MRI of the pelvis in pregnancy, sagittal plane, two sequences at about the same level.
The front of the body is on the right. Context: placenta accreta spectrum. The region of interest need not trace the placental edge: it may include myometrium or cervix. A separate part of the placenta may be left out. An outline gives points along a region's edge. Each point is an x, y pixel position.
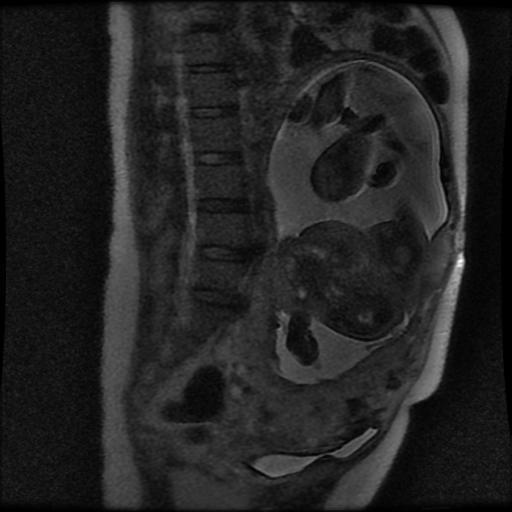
Image 1, single-shot turbo spin echo: region of interest for placenta accreta, outline (264, 187) (252, 235) (248, 312) (225, 343) (226, 408) (211, 433) (211, 452) (224, 460) (326, 452) (374, 425) (418, 368) (450, 244) (450, 213) (431, 243) (412, 313) (395, 337) (327, 382) (289, 383) (272, 366) (274, 240).
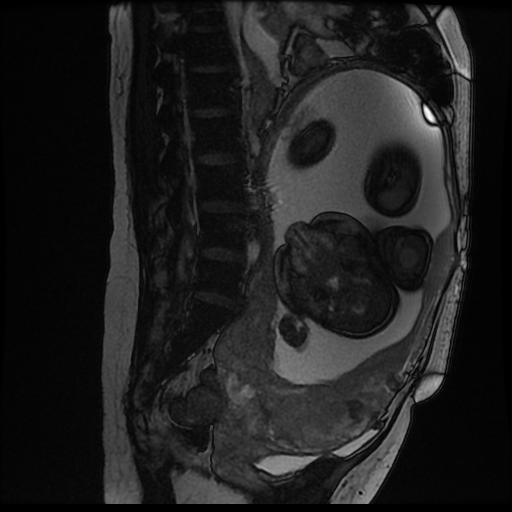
Image 2, BTFE (balanced gradient echo): region of interest, outline (454, 225) (438, 241) (409, 337) (313, 386) (287, 384) (271, 370) (277, 298) (265, 244) (238, 316) (213, 351) (221, 399) (214, 434) (224, 455) (256, 460) (267, 453) (326, 451) (376, 424) (414, 373) (427, 342) (452, 274).